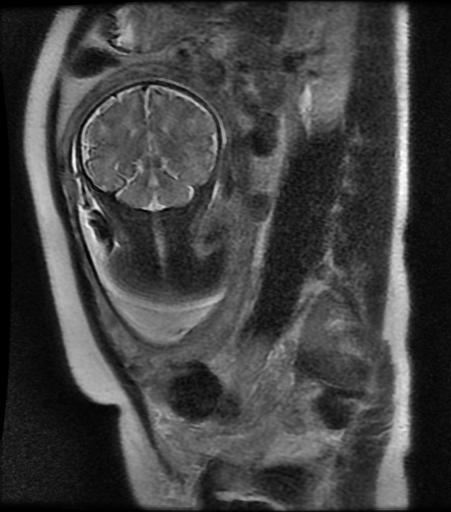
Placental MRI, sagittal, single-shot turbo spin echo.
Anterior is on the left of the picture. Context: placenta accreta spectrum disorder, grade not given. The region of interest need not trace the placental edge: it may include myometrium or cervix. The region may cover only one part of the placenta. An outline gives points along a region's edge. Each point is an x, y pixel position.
The placental region of interest takes up about 3% of the picture's area.
{"placental region of interest": "outline (66, 180) (74, 185) (78, 223) (101, 289) (120, 320) (138, 341) (159, 347) (184, 341) (219, 307) (243, 268) (244, 270) (244, 287) (238, 309) (225, 338) (210, 355) (186, 359) (177, 367) (167, 381) (162, 399) (145, 389) (123, 361) (102, 321) (84, 277) (63, 208) (62, 183)"}